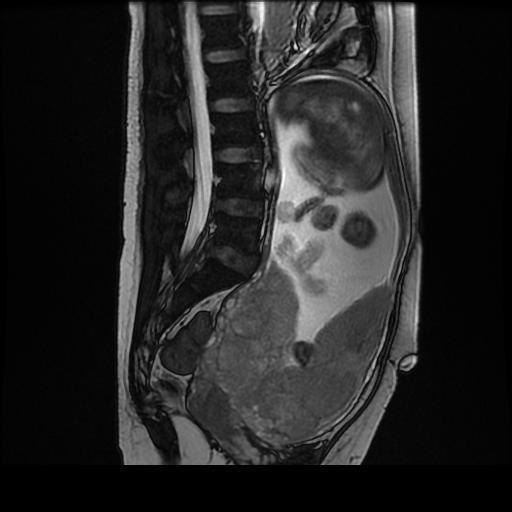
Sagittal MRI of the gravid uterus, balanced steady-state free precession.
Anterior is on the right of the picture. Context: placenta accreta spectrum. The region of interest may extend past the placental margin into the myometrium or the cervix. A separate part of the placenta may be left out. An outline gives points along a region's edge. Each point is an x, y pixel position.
Placenta accreta region of interest: outline (264, 250) (217, 317) (188, 399) (190, 418) (214, 441) (226, 443) (237, 425) (276, 445) (294, 445) (335, 427) (356, 404) (384, 343) (390, 282) (318, 327) (310, 355) (287, 364) (294, 292).
From top to bottom the region covers roughly 40% of the picture.